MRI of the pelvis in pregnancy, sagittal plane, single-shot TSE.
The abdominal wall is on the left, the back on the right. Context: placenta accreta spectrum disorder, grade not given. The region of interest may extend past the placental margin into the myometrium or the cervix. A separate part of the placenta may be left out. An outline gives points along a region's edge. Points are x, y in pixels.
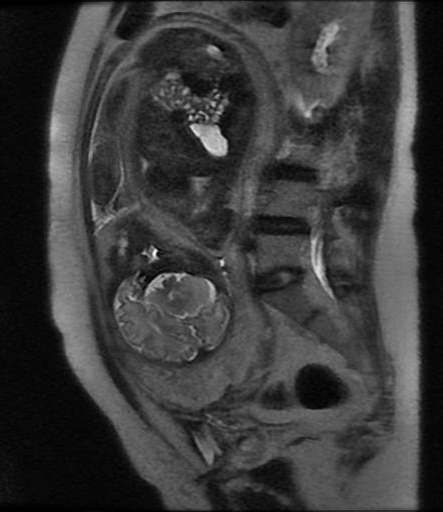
{"placenta accreta region of interest": "outline (240, 40) (264, 61) (279, 100) (278, 138) (261, 172) (258, 207) (241, 248) (253, 292) (268, 320) (270, 352) (264, 375) (249, 398) (213, 410) (175, 410) (147, 396) (120, 369) (105, 336) (108, 331) (133, 359) (176, 370) (208, 362) (225, 346) (235, 326) (237, 296) (228, 266) (260, 119) (255, 84)"}
The region is at most about 15% as thick as it is long.